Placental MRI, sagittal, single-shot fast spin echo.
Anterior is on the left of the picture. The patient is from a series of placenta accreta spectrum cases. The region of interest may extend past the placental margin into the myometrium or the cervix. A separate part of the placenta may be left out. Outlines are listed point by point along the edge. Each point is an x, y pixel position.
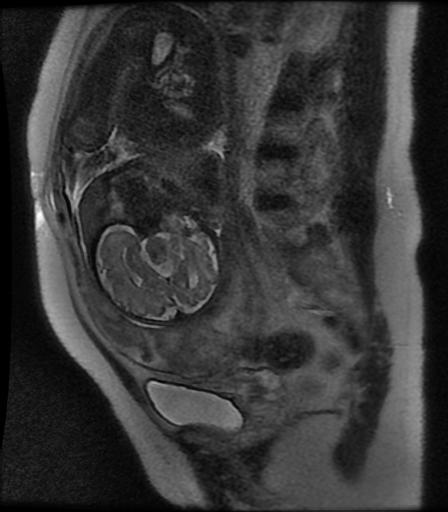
{"placental region of interest": "outline 236,208 263,314 253,337 224,365 206,374 169,373 124,357 101,334 83,300 73,238 102,297 129,321 154,329 180,328 212,307 222,281 222,245"}
The region takes up about 5% of the picture's area. From top to bottom the region covers roughly 30% of the picture.